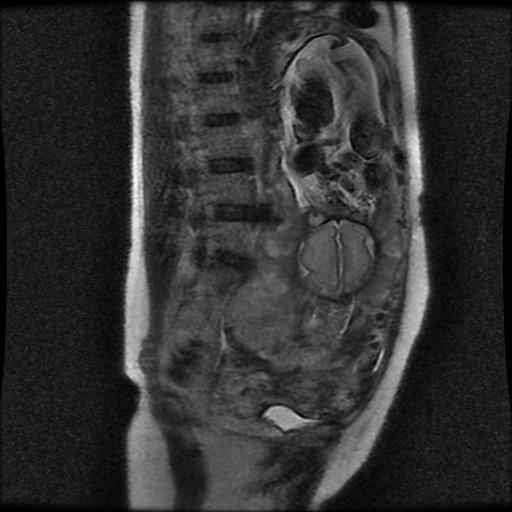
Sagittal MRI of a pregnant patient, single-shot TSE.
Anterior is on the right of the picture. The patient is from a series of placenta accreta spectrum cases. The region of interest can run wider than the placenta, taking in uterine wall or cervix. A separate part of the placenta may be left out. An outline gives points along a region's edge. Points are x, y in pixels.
Placenta accreta region of interest: outline (276, 154) (266, 164) (276, 218) (261, 239) (250, 277) (225, 308) (217, 394) (235, 407) (278, 400) (333, 419) (353, 408) (373, 375) (402, 251) (386, 203) (378, 201) (378, 263) (369, 285) (339, 336) (322, 345) (307, 340) (303, 324) (311, 302) (299, 287) (294, 262) (301, 213).
The region takes up about 8% of the picture's area. It spans about 50% of the picture's height.